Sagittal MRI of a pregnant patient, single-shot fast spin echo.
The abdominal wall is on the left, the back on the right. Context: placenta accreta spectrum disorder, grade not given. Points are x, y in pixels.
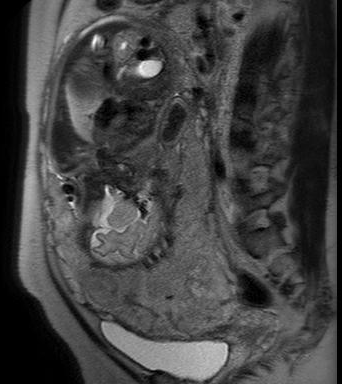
Position of the maternal vertebral body: (262, 53) and (242, 139).
Position of the placenta: (92, 280) and (127, 299).
Position of the rectum or sigmoid colon: (253, 291) and (285, 346).
Position of the maternal bladder: (178, 359).